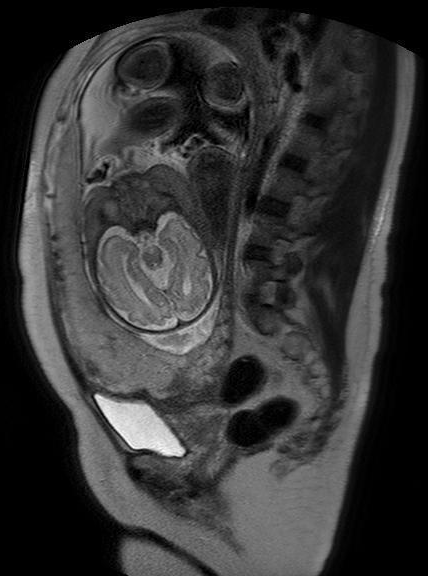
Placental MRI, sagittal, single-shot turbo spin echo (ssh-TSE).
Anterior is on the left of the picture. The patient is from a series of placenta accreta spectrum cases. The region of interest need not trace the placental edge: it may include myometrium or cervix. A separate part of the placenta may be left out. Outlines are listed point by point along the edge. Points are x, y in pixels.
At its thickest the region of interest for placenta accreta measures about 20% of its long extent.
Region of interest for placenta accreta: outline (68, 107) (76, 109) (81, 131) (82, 268) (102, 315) (145, 345) (176, 356) (207, 345) (226, 325) (225, 351) (212, 387) (181, 410) (155, 405) (144, 393) (123, 397) (99, 391) (79, 375) (61, 331) (45, 233) (42, 166) (47, 132).